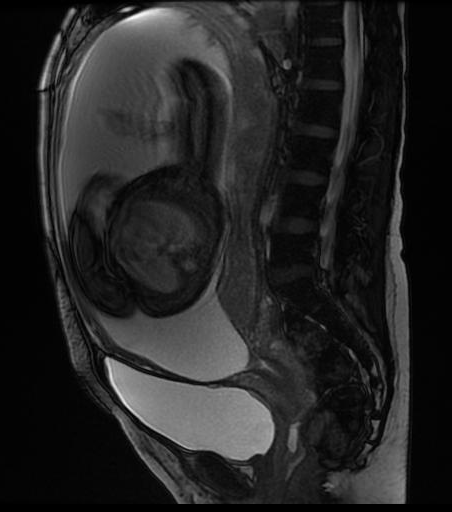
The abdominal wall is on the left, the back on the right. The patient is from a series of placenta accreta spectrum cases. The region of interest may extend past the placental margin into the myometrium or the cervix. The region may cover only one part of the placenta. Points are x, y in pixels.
Sagittal MRI of a pregnant patient, balanced turbo field echo.
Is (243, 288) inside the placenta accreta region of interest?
Yes.
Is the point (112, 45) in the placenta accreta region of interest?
No, it lies outside the region.